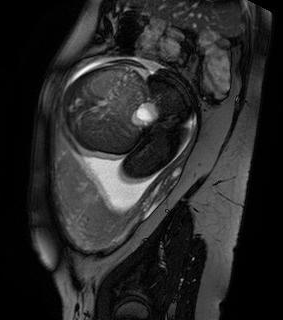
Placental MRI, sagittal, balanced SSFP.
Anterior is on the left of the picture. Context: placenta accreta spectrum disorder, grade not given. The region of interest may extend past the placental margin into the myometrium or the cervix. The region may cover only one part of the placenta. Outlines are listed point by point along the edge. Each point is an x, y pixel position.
From top to bottom the placenta accreta region of interest covers roughly 40% of the picture. It takes up about 6% of the picture's area.
Position of the placenta accreta region of interest: outline (59, 133) (110, 210) (126, 211) (141, 199) (142, 216) (132, 234) (110, 252) (91, 257) (78, 250) (60, 222) (50, 182) (52, 147).